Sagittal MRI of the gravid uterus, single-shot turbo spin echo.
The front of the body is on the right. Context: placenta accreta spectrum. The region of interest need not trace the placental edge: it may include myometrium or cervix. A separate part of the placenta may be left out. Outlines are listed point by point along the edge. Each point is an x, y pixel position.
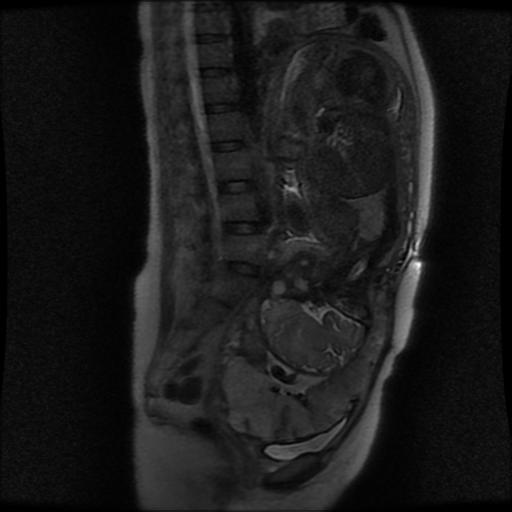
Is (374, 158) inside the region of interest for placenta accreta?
No, it is outside.
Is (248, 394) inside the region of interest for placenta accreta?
Yes, it lies within the region.
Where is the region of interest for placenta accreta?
Region of interest for placenta accreta: outline 390,269 373,271 374,323 359,354 331,380 301,394 283,395 269,376 254,293 241,303 223,335 208,405 234,438 257,446 299,443 347,416 383,344.